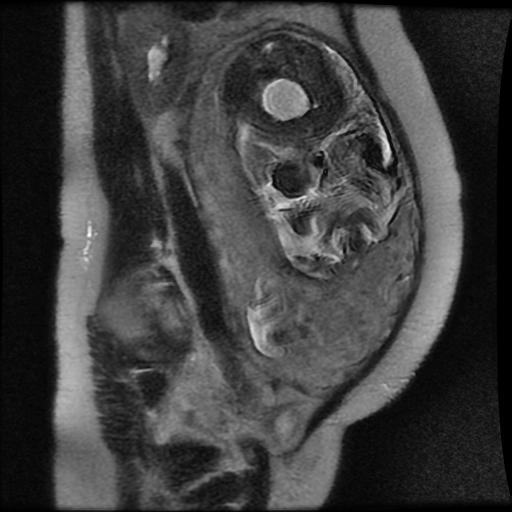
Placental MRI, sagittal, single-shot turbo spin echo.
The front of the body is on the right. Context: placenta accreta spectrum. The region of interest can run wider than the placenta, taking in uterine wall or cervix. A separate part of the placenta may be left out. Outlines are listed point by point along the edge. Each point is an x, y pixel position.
From top to bottom the region of interest for placenta accreta covers roughly 60% of the picture. It fills about 9% of the picture.
{"region of interest for placenta accreta": "outline 208,86 194,109 193,168 222,262 227,317 235,345 250,367 270,380 308,391 325,390 380,345 404,306 416,274 409,205 403,195 381,238 360,265 342,278 326,280 313,293 311,312 285,353 267,355 257,348 248,330 249,300 261,272 285,261 223,111"}